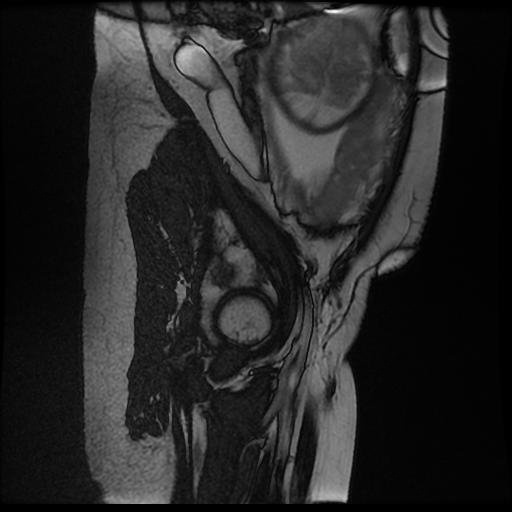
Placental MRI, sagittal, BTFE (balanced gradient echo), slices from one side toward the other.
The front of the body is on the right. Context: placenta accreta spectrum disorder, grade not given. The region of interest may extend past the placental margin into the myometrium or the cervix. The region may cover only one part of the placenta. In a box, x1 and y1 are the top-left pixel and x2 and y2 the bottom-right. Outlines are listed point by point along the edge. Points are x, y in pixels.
Image 1: placental region of interest, outline 385,77 350,123 319,198 309,202 317,220 352,224 381,179 405,103.
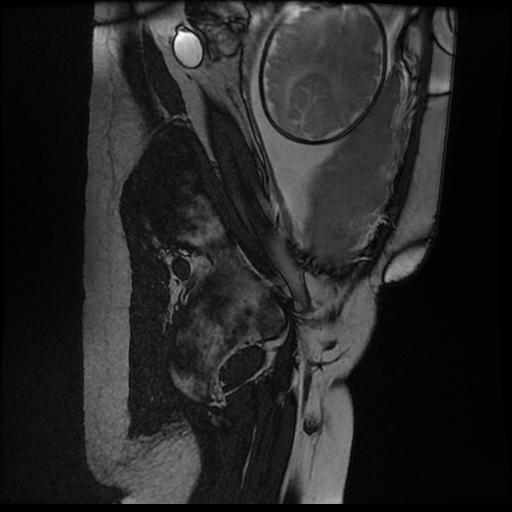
Image 2: region of interest, outline 393,66 379,101 318,172 307,241 330,264 362,257 389,204 410,125 409,94.
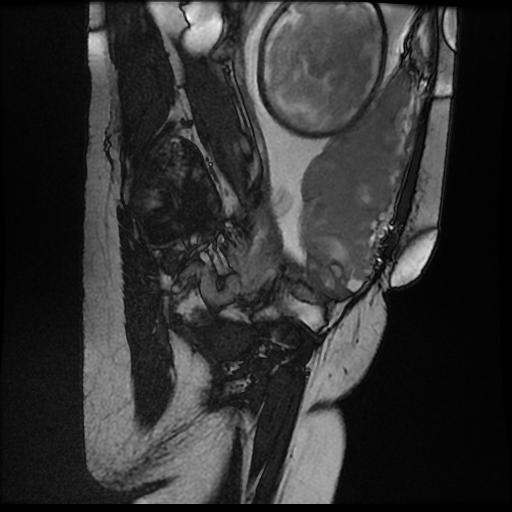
Image 3: region of interest, outline 402,63 362,121 310,163 301,262 279,250 264,184 249,242 257,289 282,280 298,298 327,306 357,290 376,266 421,108.
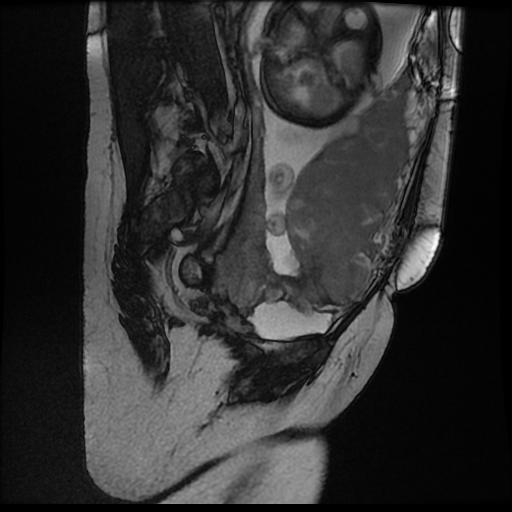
Image 4: region of interest, outline 406,67 357,119 350,135 333,140 303,168 287,212 302,262 301,276 274,271 264,249 262,161 254,116 243,202 211,268 209,294 226,317 253,317 258,306 277,301 308,316 315,310 341,314 362,301 397,240 403,191 415,156 410,70.
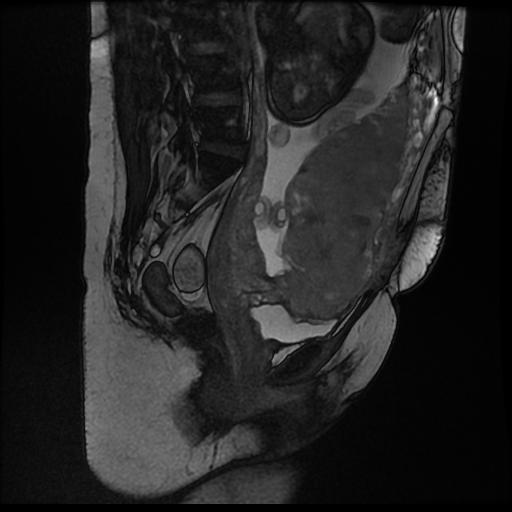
Image 5: region of interest, outline 405,83 307,157 287,195 289,257 272,275 252,232 263,152 251,122 246,163 207,256 210,300 218,310 232,314 279,305 296,323 334,322 378,288 398,250 401,209 429,128.
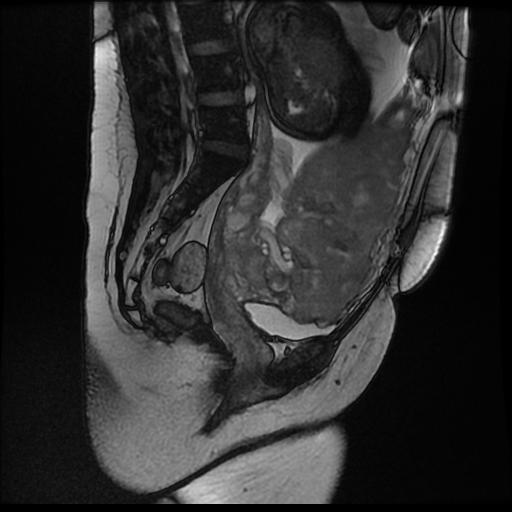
Image 6: region of interest, outline 410,90 393,99 374,124 312,151 298,165 277,225 282,255 260,220 271,209 274,148 257,113 246,170 223,194 214,217 203,293 208,307 273,305 320,330 358,304 380,279 421,148 424,111.
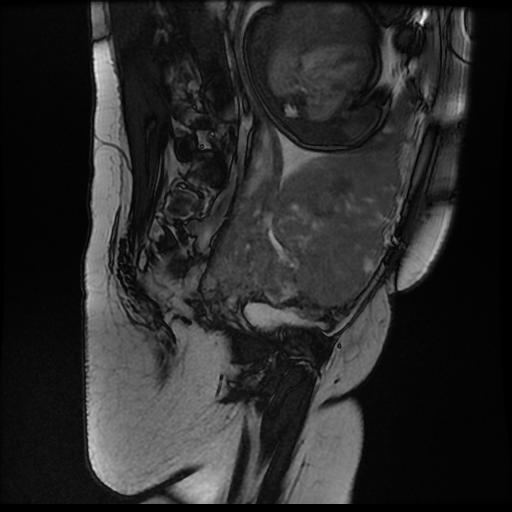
Image 7: region of interest, outline 415,82 406,82 366,145 311,161 280,191 278,138 253,110 232,205 201,285 218,304 232,312 259,301 275,309 288,305 313,320 344,314 388,248 420,146.
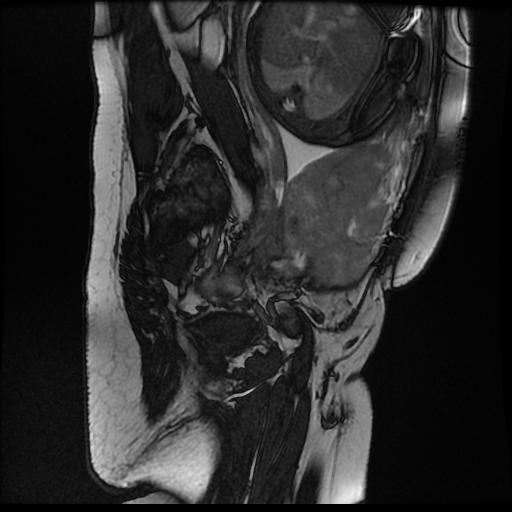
Image 8: region of interest, box x1=242 y1=106 x2=408 y2=289.
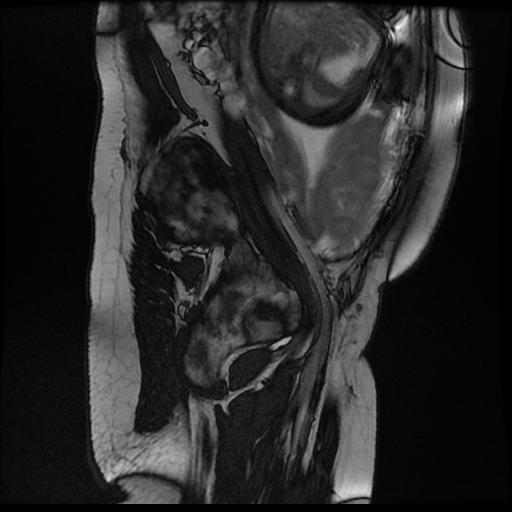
Image 9: region of interest, outline 243,76 251,127 282,201 322,258 353,251 401,176 401,118 387,108 363,109 329,141 327,166 310,187 284,119.
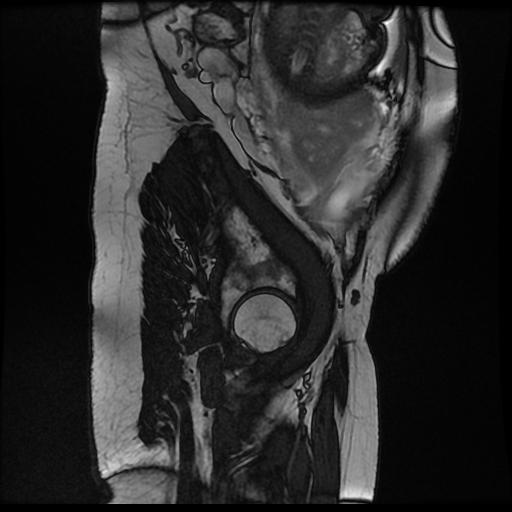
Image 10: region of interest, outline 254,48 255,102 264,131 304,212 325,225 374,189 395,133 362,89 316,110 302,109 272,84.